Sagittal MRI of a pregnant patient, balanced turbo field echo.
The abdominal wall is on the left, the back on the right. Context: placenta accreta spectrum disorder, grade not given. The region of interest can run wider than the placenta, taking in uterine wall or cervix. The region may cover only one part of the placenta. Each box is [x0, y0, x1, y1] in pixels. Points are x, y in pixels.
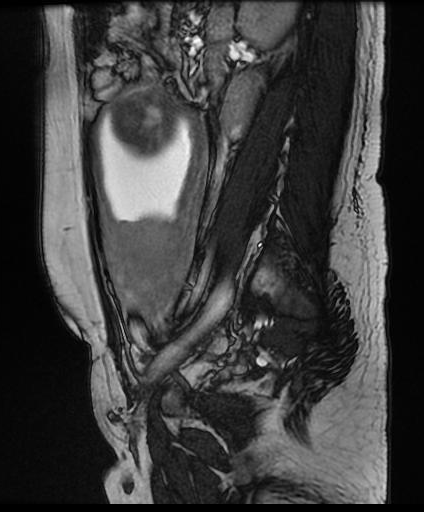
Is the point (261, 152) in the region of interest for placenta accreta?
No, it lies outside the region.
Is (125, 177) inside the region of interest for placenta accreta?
No, it lies outside the region.
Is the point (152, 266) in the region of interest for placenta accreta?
Yes, it is inside.
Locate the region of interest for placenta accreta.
Region of interest for placenta accreta: box [96, 214, 197, 321].